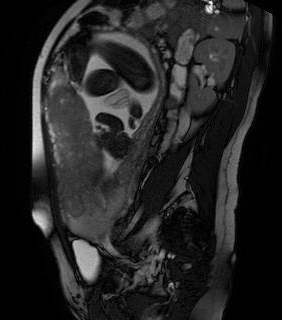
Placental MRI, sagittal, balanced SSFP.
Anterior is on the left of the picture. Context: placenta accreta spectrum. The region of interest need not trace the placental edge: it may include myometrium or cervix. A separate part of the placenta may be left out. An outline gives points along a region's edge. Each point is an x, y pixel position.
{"placental region of interest": "outline 55,87 72,88 86,109 88,131 100,152 99,202 105,208 107,184 128,156 134,134 157,102 159,108 136,195 127,214 99,243 71,232 61,221 44,112 45,97"}
The region spans about 50% of the picture's height.